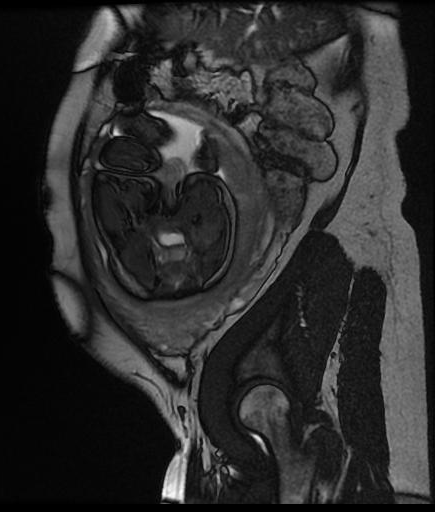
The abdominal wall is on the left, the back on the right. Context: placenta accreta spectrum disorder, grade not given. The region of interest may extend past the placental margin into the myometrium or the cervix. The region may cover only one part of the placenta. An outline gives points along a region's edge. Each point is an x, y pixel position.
Placental MRI, sagittal, balanced steady-state free precession.
The placenta accreta region of interest spans about 45% of the picture's height.
Placenta accreta region of interest: outline 206,122 231,125 250,150 269,198 270,239 254,274 217,326 184,353 169,353 134,330 99,291 92,244 106,281 118,293 143,304 193,301 228,275 241,238 240,204 220,158 217,138 207,131.